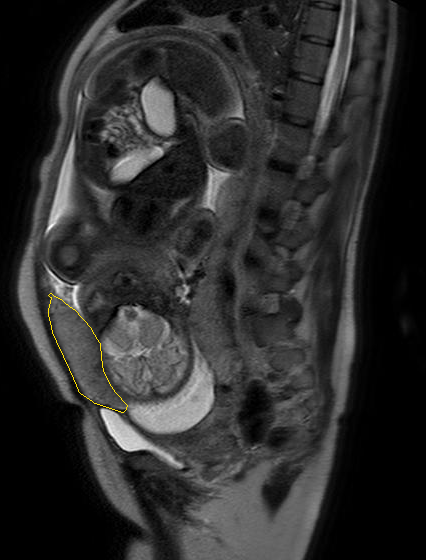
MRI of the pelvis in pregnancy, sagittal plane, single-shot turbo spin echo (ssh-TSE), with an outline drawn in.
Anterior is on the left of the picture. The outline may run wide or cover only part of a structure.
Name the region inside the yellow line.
The placental region of interest. At its thickest the region measures about 25% of its long extent. It takes up about 1% of the picture's area.